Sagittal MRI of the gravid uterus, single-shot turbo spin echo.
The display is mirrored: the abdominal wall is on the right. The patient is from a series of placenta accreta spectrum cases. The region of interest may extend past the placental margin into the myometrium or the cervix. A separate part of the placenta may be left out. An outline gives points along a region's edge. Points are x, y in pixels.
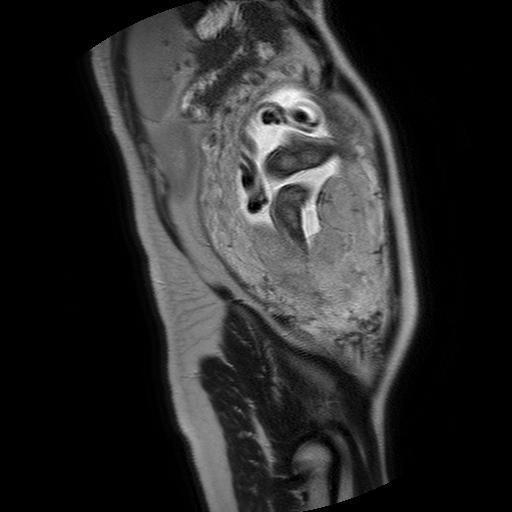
The placental region of interest is at most about 50% as thick as it is long.
Position of the placental region of interest: outline 361,148 348,175 334,178 320,194 310,255 251,225 274,317 304,337 343,343 370,331 385,304 385,227.